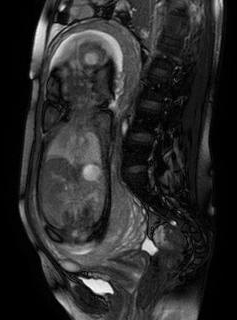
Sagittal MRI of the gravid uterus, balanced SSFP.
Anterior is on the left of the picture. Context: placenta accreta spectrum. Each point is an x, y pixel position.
Maternal vertebral body: (171, 45) and (137, 153).
Placenta: (121, 209).
Maternal bladder: (100, 286).